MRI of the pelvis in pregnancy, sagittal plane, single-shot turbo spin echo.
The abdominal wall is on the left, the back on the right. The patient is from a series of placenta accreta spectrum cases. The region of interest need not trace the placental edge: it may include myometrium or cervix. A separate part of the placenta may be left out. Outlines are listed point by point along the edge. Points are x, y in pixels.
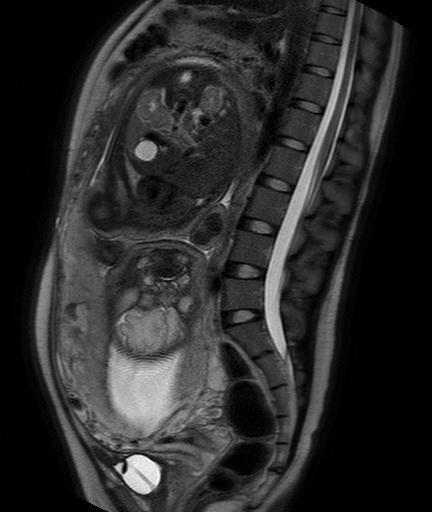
Measurements: From top to bottom the placenta accreta region of interest covers roughly 45% of the picture. It takes up about 4% of the picture's area.
Placenta accreta region of interest: outline 77,202 82,204 83,228 108,315 109,413 134,444 109,445 94,434 72,406 58,369 54,351 58,272.